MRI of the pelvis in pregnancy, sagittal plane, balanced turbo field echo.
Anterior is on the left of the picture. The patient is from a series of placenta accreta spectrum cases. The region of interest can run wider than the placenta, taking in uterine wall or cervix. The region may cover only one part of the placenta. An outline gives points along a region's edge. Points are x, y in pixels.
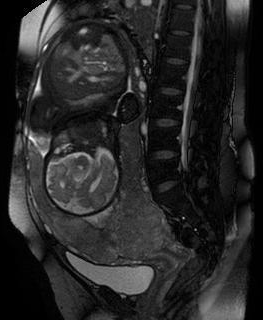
Placenta accreta region of interest: outline 140,120 143,140 142,177 149,198 162,212 172,239 185,246 190,253 179,266 169,270 150,263 96,264 74,254 42,224 29,191 26,136 41,157 41,188 52,206 65,216 79,218 97,229 102,229 122,191 122,127.
Measurements: The region spans about 45% of the picture's height. It fills about 11% of the picture.